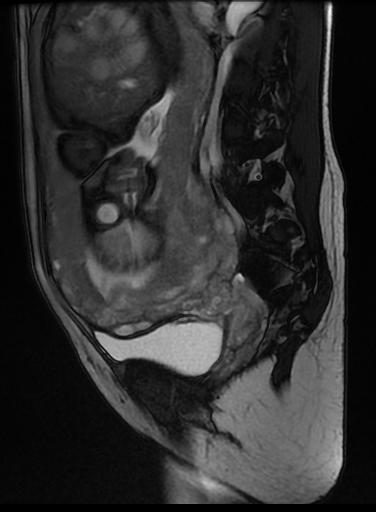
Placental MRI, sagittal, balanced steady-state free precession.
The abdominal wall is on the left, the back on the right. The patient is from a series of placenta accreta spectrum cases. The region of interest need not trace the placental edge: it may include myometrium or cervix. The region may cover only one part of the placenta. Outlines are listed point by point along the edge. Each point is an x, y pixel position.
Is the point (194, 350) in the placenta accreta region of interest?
No, it lies outside the region.
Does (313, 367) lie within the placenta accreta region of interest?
No, it is outside.
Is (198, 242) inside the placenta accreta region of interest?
Yes, it is inside.
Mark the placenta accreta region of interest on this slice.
Placenta accreta region of interest: outline (182, 1) (212, 59) (210, 109) (197, 166) (202, 184) (223, 218) (235, 256) (234, 268) (229, 281) (208, 300) (175, 318) (124, 336) (88, 321) (61, 288) (46, 236) (41, 165) (52, 158) (74, 183) (82, 263) (102, 304) (117, 288) (145, 288) (168, 246) (164, 138) (168, 114) (182, 89) (187, 66) (183, 30) (173, 11).